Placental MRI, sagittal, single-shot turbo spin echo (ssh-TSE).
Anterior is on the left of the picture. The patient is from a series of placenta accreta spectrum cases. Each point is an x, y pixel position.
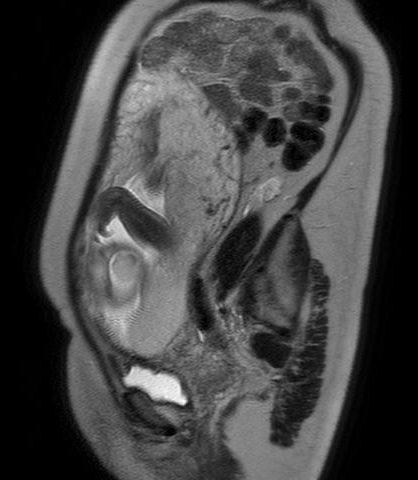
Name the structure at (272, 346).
Rectum or sigmoid colon.
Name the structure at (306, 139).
Maternal bowel.
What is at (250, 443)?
Gluteal muscle.
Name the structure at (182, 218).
Placenta.
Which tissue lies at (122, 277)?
Fetal limb.